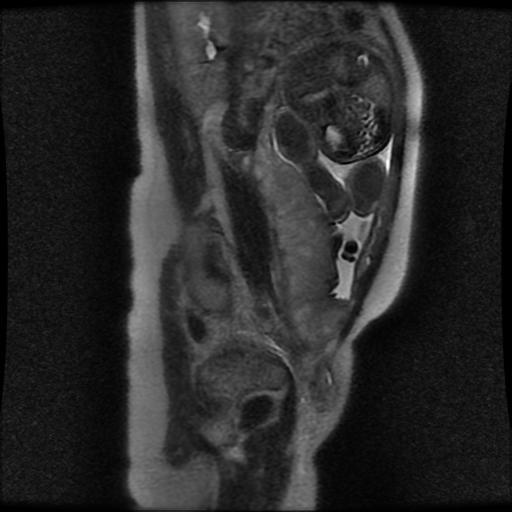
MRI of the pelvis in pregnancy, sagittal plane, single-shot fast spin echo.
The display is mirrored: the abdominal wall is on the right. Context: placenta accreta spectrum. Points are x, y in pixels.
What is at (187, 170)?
Paraspinal muscle.
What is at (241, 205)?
Iliopsoas muscle.
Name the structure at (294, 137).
Fetal limb.
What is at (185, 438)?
Gluteal muscle.
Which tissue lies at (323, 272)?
Placenta.